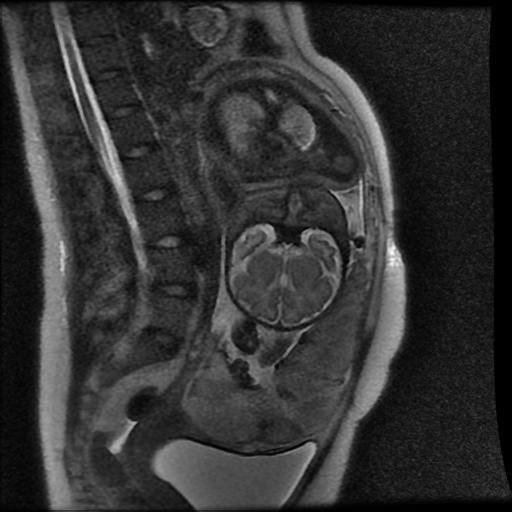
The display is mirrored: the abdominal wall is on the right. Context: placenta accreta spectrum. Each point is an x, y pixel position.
Sagittal MRI of a pregnant patient, single-shot turbo spin echo.
Position of the fetal trunk: (297, 121) and (213, 133).
Position of the fetal brain: (305, 269).
Position of the placenta: (308, 358) and (215, 428).
Position of the rectum or sigmoid colon: (110, 417).
Position of the maternal bladder: (166, 465) and (238, 477).